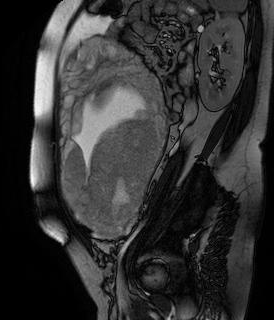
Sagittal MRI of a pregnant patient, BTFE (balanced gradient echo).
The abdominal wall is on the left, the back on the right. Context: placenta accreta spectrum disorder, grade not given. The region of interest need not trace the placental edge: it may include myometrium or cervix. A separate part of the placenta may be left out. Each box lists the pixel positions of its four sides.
Measurements: The placental region of interest spans about 40% of the picture's height. It is at most about 45% as thick as it is long.
Position of the placental region of interest: box left=60, top=108, right=165, bottom=238.